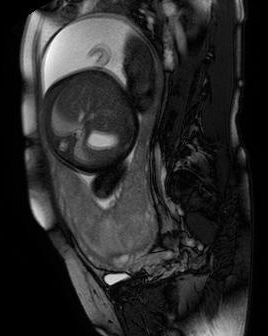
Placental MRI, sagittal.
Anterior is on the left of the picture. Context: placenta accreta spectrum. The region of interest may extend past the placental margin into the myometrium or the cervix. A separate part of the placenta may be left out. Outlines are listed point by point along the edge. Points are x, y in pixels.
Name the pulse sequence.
BTFE (balanced gradient echo).
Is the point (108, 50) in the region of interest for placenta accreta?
No, it lies outside the region.
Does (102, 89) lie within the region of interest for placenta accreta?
No.
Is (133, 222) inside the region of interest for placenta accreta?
Yes.
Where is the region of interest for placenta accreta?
Region of interest for placenta accreta: outline 156,103 148,163 159,224 151,249 119,272 101,271 86,258 57,208 42,136 54,161 79,179 99,210 110,212 120,198 146,117.